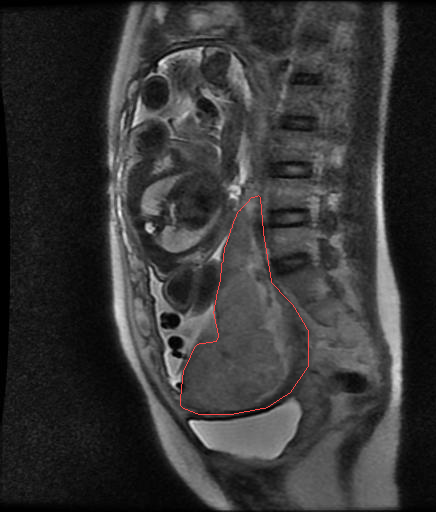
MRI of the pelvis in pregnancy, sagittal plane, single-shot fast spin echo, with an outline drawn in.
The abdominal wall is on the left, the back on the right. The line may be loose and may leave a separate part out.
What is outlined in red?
The region of interest for placenta accreta. It spans about 40% of the picture's height.